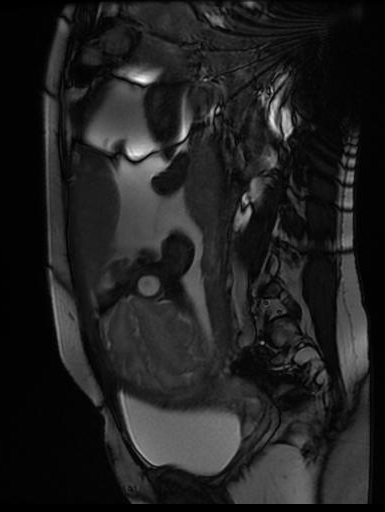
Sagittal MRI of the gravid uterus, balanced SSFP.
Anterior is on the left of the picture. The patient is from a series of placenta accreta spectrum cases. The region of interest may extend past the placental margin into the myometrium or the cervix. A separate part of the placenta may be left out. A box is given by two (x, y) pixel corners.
Position of the placenta accreta region of interest: box (68, 153)-(119, 288).
The region spans about 25% of the picture's height.